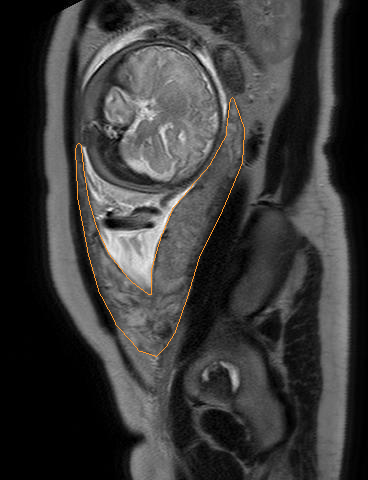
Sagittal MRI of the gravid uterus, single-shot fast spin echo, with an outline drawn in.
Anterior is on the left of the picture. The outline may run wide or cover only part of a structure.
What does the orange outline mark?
The placental region of interest. It spans about 55% of the picture's height.